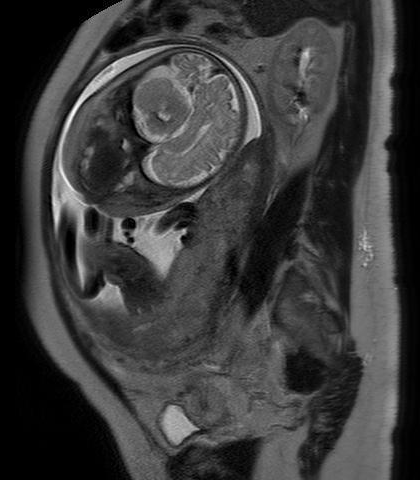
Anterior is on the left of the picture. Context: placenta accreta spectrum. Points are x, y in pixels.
Sagittal MRI of the gravid uterus, single-shot turbo spin echo.
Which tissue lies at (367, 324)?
Subcutaneous fat.
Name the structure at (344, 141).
Paraspinal muscle.
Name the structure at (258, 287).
Iliopsoas muscle.
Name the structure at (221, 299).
Placenta.
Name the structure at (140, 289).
Fetal limb.